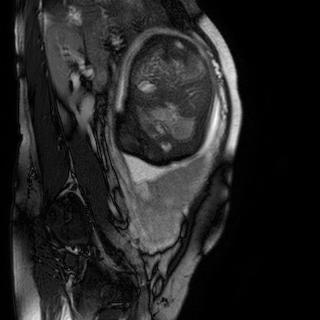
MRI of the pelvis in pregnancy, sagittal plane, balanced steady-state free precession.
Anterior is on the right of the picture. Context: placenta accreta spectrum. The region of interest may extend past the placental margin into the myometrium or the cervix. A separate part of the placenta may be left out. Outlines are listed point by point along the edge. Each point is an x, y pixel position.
Region of interest for placenta accreta: outline (202, 157) (153, 180) (124, 183) (130, 232) (144, 252) (162, 250) (178, 236) (188, 206) (208, 175).
Measurements: The region fills about 5% of the picture.